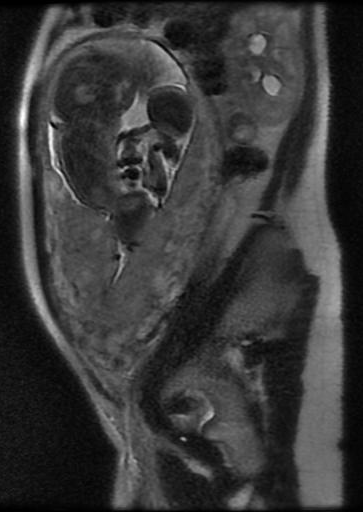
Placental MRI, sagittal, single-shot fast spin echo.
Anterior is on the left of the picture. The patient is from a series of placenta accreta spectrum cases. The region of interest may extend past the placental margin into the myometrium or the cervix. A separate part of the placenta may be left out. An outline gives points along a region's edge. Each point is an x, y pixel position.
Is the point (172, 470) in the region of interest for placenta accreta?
No, it is outside.
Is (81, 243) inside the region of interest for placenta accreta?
Yes, it lies within the region.
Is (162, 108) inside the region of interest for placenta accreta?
No, it lies outside the region.
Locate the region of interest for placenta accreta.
Region of interest for placenta accreta: outline (191, 86) (204, 96) (219, 131) (220, 179) (206, 228) (156, 343) (131, 368) (108, 369) (76, 346) (57, 311) (43, 254) (41, 175) (47, 170) (70, 202) (107, 221) (116, 261) (112, 285) (145, 239) (191, 146).